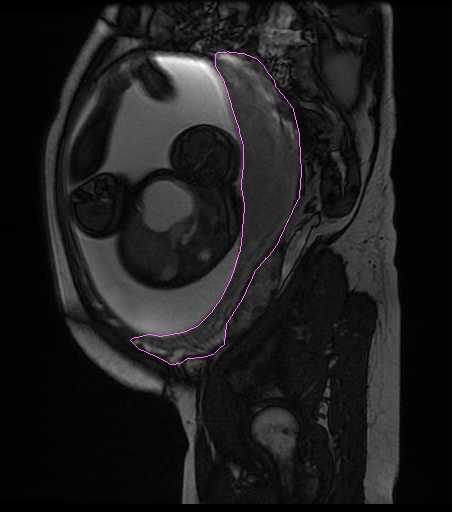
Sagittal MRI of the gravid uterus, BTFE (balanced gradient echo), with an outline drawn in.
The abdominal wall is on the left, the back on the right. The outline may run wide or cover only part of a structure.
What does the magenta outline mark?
The placenta accreta region of interest. It takes up about 6% of the picture's area.